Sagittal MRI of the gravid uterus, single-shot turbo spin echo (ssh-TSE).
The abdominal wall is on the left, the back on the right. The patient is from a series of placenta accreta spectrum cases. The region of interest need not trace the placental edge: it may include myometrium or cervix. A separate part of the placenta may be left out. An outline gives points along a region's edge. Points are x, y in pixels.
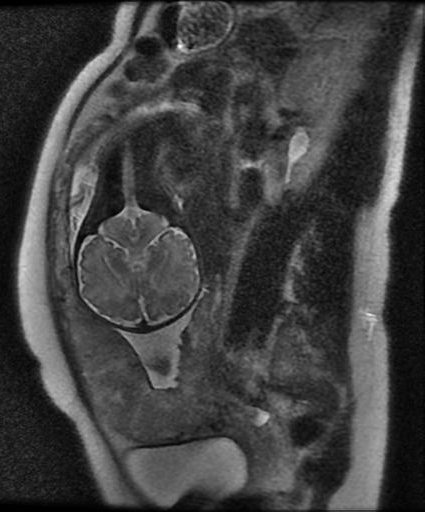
{"region of interest for placenta accreta": "outline 60,268 68,268 76,295 133,349 149,387 159,391 179,388 183,331 202,300 220,287 209,349 215,384 233,405 259,406 270,416 259,433 239,440 213,434 139,443 115,430 95,410 75,365 59,312"}
The region spans about 35% of the picture's height.